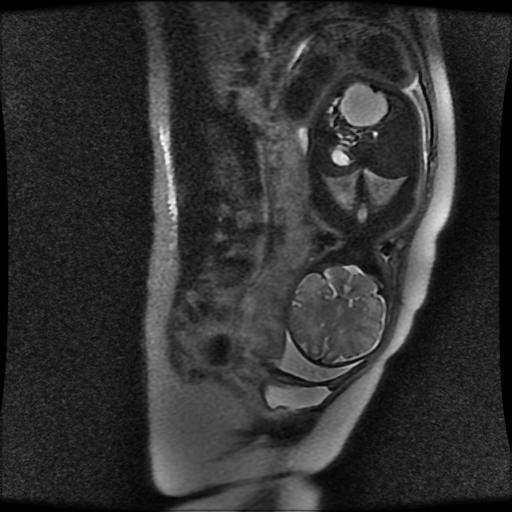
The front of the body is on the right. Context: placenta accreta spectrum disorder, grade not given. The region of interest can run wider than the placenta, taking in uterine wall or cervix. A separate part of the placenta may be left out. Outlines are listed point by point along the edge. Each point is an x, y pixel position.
Placental MRI, sagittal.
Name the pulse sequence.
Single-shot turbo spin echo.
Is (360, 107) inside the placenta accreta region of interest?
No, it lies outside the region.
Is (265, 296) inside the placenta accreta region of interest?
Yes, it lies within the region.
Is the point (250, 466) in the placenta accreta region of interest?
No.
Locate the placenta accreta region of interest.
Placenta accreta region of interest: outline 273,115 263,121 271,196 267,259 236,308 235,365 240,378 254,382 271,378 280,361 285,290 300,269 312,227 300,155 287,125.